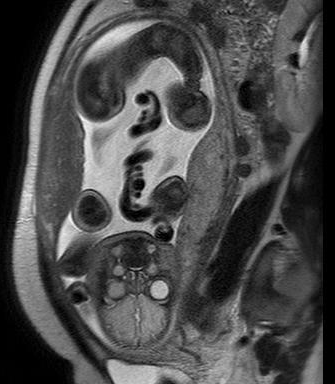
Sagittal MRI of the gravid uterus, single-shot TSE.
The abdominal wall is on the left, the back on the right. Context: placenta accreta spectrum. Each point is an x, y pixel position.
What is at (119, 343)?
Fetal brain.
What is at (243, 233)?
Iliopsoas muscle.
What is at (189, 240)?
Placenta.
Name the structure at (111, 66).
Fetal limb.
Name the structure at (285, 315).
Gluteal muscle.